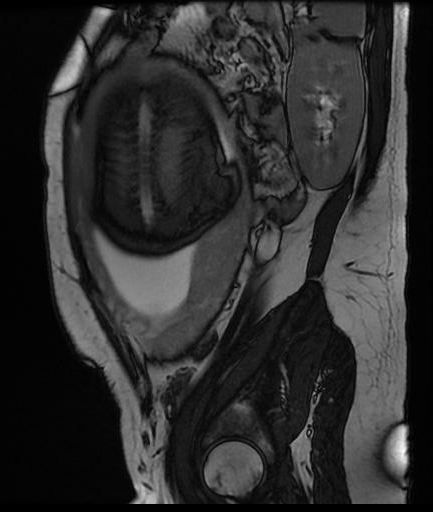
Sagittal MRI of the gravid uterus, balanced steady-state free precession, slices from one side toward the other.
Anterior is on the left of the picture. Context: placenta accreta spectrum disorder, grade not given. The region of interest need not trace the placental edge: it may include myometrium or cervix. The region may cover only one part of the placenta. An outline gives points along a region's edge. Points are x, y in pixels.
Image 1: region of interest for placenta accreta, outline (243, 194) (242, 255) (217, 313) (177, 359) (148, 359) (133, 339) (131, 317) (156, 320) (178, 311) (189, 293) (196, 247).
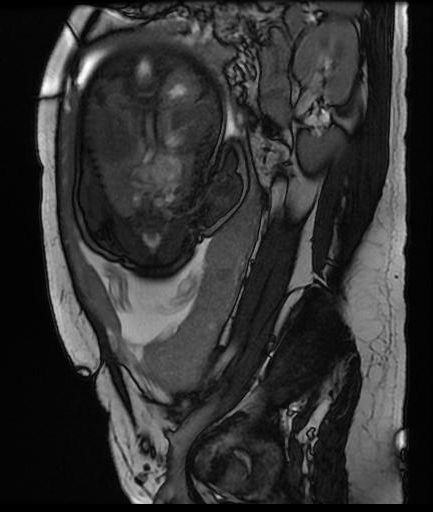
Image 2: region of interest, outline (251, 183) (258, 187) (261, 203) (258, 231) (215, 340) (193, 383) (181, 389) (151, 386) (123, 366) (107, 327) (92, 315) (62, 221) (66, 210) (124, 338) (133, 353) (142, 353) (178, 333) (186, 323) (204, 280) (211, 245) (247, 201).
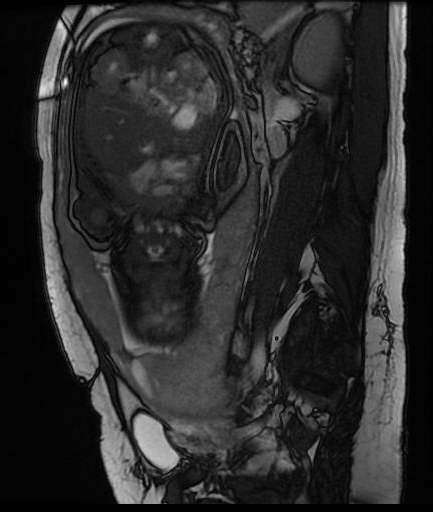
Image 3: region of interest, outline (69, 150) (69, 219) (108, 291) (119, 333) (133, 354) (172, 350) (194, 323) (210, 291) (222, 219) (248, 174) (258, 167) (254, 227) (225, 357) (225, 412) (199, 418) (171, 416) (153, 409) (122, 377) (112, 350) (68, 280) (59, 243) (58, 191) (63, 158).
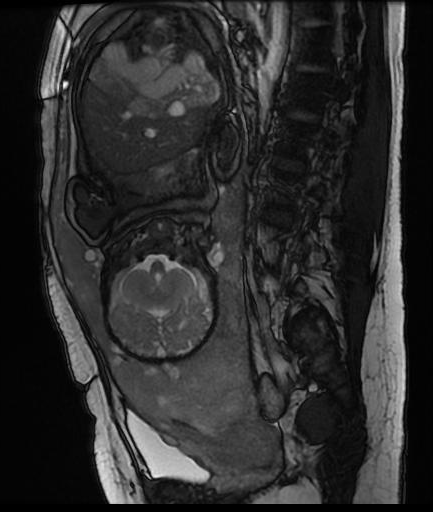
Image 4: region of interest, outline (68, 167) (60, 191) (62, 205) (70, 230) (98, 273) (97, 293) (106, 337) (117, 353) (160, 365) (192, 358) (214, 332) (219, 213) (226, 192) (241, 177) (239, 287) (258, 399) (264, 418) (277, 428) (275, 455) (269, 465) (251, 471) (213, 470) (163, 441) (155, 428) (127, 406) (102, 350) (69, 294) (59, 259) (52, 209) (57, 176).
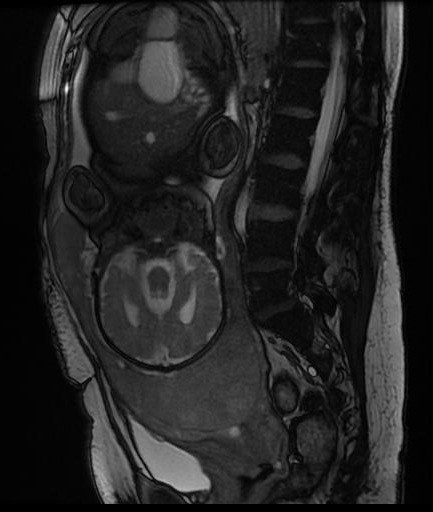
Image 5: region of interest, outline (63, 216) (79, 233) (94, 329) (138, 373) (182, 372) (221, 336) (229, 321) (225, 252) (234, 236) (243, 307) (267, 368) (269, 403) (279, 425) (274, 458) (250, 470) (227, 467) (193, 456) (135, 421) (68, 297) (53, 245).
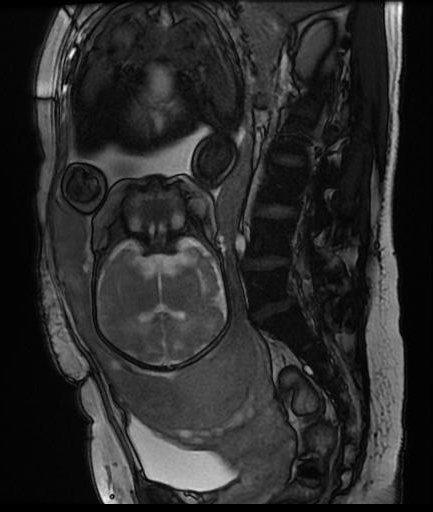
Image 6: region of interest, outline (51, 197) (87, 224) (98, 345) (139, 374) (172, 376) (216, 354) (232, 324) (237, 279) (272, 358) (277, 419) (289, 438) (284, 458) (264, 473) (231, 466) (212, 447) (178, 446) (146, 424) (97, 367) (70, 316) (46, 226).
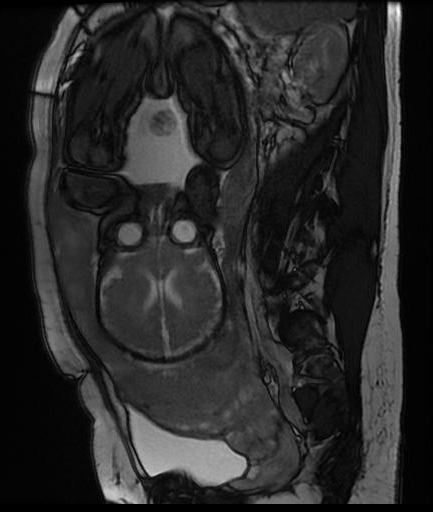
Image 7: region of interest, outline (236, 167) (250, 171) (234, 250) (261, 390) (255, 408) (236, 427) (220, 434) (179, 434) (140, 411) (114, 386) (96, 350) (69, 316) (57, 277) (55, 201) (83, 216) (88, 233) (89, 289) (98, 329) (119, 355) (131, 361) (148, 369) (175, 367) (211, 350) (228, 315) (226, 223).
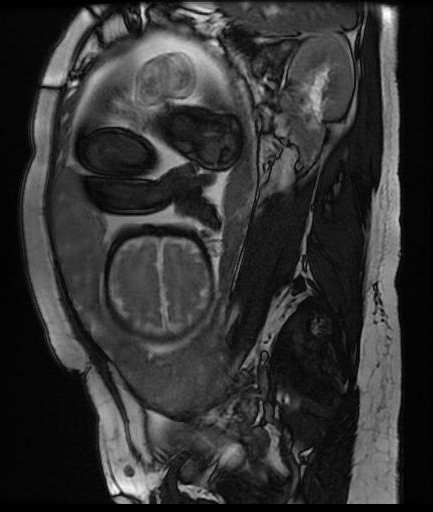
Image 8: region of interest, outline (246, 161) (246, 236) (224, 308) (220, 394) (207, 407) (185, 416) (150, 409) (122, 383) (113, 359) (92, 338) (70, 301) (52, 219) (59, 172) (70, 168) (100, 227) (97, 262) (91, 273) (97, 312) (142, 345) (158, 354) (170, 354) (180, 352) (202, 333) (215, 304) (229, 234) (228, 188) (234, 170).
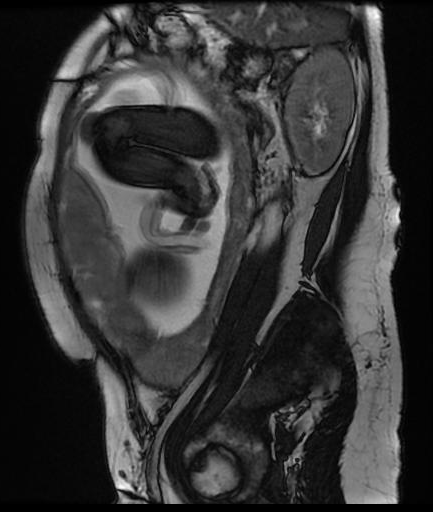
Image 9: region of interest, outline (239, 130) (249, 156) (249, 214) (242, 252) (225, 287) (218, 319) (206, 346) (185, 379) (164, 388) (145, 381) (110, 345) (85, 309) (71, 279) (61, 241) (59, 211) (66, 155) (78, 166) (95, 194) (119, 261) (122, 282) (134, 306) (145, 324) (167, 342) (183, 335) (207, 315) (225, 268) (235, 195).
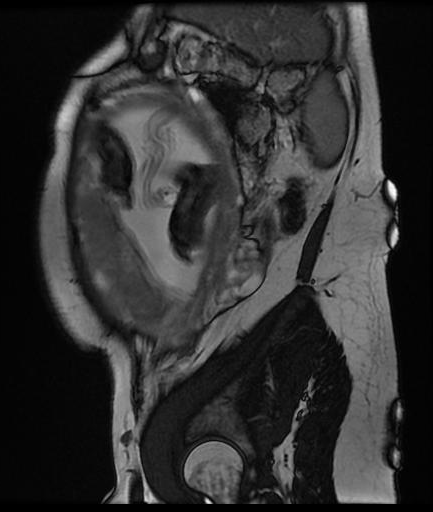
Image 10: region of interest, outline (83, 179) (110, 206) (159, 283) (188, 301) (198, 293) (208, 269) (223, 198) (234, 206) (232, 237) (221, 278) (198, 322) (178, 337) (129, 331) (110, 302) (86, 259) (80, 211).